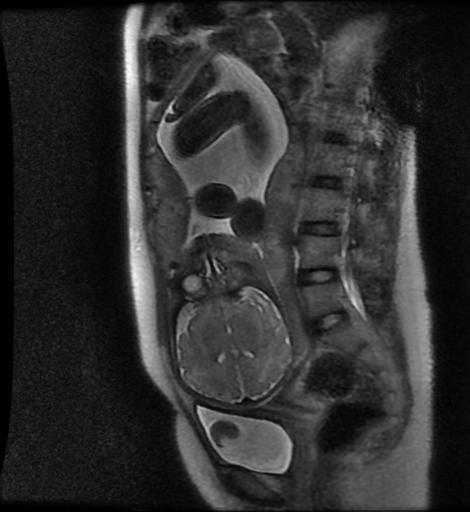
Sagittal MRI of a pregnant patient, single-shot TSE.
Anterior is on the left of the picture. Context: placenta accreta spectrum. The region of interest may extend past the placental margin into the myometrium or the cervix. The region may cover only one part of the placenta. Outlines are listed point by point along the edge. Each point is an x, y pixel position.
Placental region of interest: outline 298,139 303,139 304,166 291,249 295,292 306,313 311,339 303,365 302,387 309,395 321,397 324,410 316,423 287,421 258,410 274,401 291,380 295,365 296,340 288,312 266,262 265,248 269,218 266,185 283,152.
Measurements: The region takes up about 3% of the picture's area.